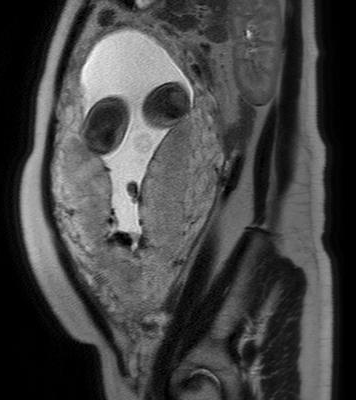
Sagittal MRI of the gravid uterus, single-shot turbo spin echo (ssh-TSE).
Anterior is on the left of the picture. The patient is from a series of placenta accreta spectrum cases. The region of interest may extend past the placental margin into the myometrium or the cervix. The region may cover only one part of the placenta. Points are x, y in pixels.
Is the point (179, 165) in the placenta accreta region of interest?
Yes, it lies within the region.
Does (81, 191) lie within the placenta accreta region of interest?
Yes, it is inside.
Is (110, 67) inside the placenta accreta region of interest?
No, it is outside.